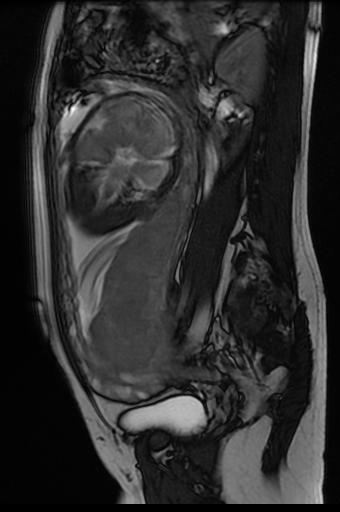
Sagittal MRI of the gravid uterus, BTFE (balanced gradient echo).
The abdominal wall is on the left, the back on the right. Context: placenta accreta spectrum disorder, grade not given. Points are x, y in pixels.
Maternal bowel: (137, 29).
Fetal brain: (78, 184).
Paraspinal muscle: (269, 209).
Placenta: (157, 277).
Gluteal muscle: (294, 353) and (286, 409).
Maternal bladder: (184, 413).